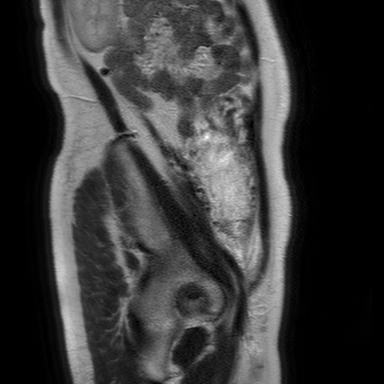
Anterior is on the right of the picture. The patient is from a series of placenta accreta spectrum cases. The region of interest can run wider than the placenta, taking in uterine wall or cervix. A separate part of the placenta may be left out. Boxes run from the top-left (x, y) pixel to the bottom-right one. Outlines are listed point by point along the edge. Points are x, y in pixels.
Placental MRI, sagittal, single-shot TSE, slices from one side toward the other.
Image 1: placental region of interest, box (180, 132) to (258, 240).
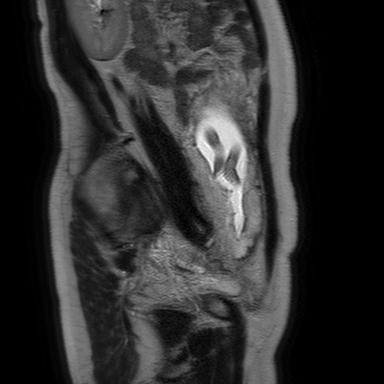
Image 2: region of interest, outline 250,138 250,165 246,175 244,199 246,224 237,237 233,234 233,203 229,191 213,176 206,159 198,149 187,146 186,155 200,187 211,223 210,256 221,267 236,267 244,261 262,232 265,216 264,190.
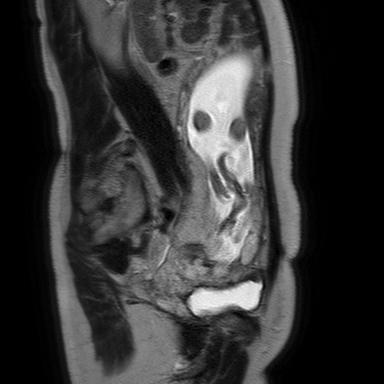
Image 3: region of interest, outline 184,143 177,144 185,180 182,201 167,255 159,263 154,281 161,290 183,296 197,285 222,288 247,278 262,279 268,272 269,252 267,207 261,186 250,186 249,237 239,256 226,264 216,256 221,238 214,231 215,205 203,163.
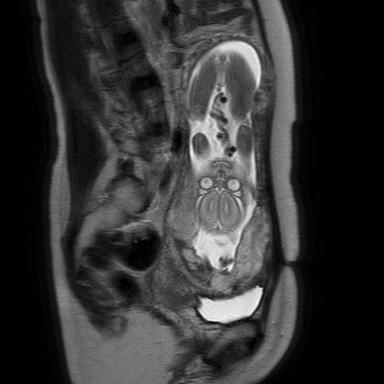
Image 4: region of interest, outline 185,154 165,217 161,254 147,278 159,303 174,307 196,306 198,294 212,299 231,297 258,282 268,268 272,241 263,195 255,216 242,235 236,268 230,273 209,268 191,246 196,227 193,214 195,181.
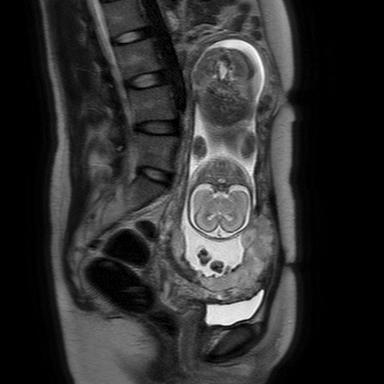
Image 5: region of interest, outline 183,164 174,196 158,226 156,246 145,278 169,306 183,310 194,304 247,299 260,289 272,265 276,239 263,173 257,217 244,233 247,249 242,265 215,278 206,278 198,275 187,263 184,240 177,224 186,189 187,172.
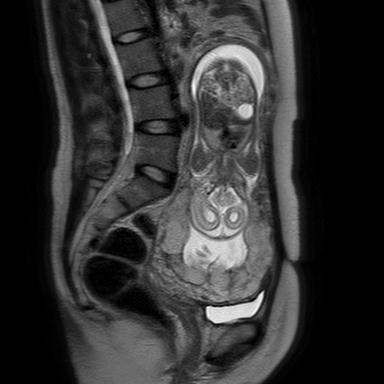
Image 6: region of interest, outline 264,168 253,190 254,218 245,228 247,262 243,267 228,269 216,263 205,270 194,268 182,259 188,237 190,194 188,173 182,170 164,209 146,270 146,277 163,306 182,309 208,302 246,300 262,286 273,269 274,251 272,212.
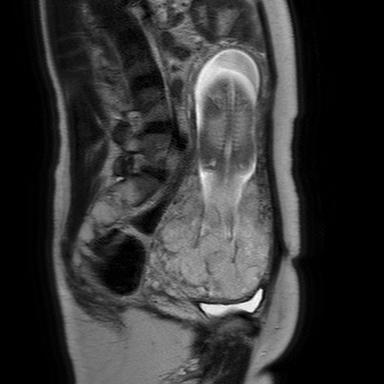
Image 7: region of interest, box (144, 163) to (272, 303).
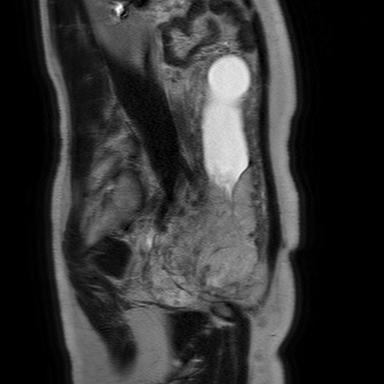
Image 8: region of interest, box (154, 163) to (266, 300).